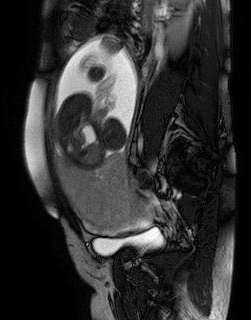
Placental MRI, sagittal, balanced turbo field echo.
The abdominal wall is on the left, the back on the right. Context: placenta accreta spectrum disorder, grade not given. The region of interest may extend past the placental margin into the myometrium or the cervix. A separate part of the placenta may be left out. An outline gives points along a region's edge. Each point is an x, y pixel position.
Region of interest for placenta accreta: outline 126,148 129,171 138,187 155,197 160,210 154,223 142,232 118,237 97,235 83,228 67,201 54,168 56,158 67,167 89,171.
At its thickest the region measures about 60% of its long extent. It takes up about 7% of the picture's area.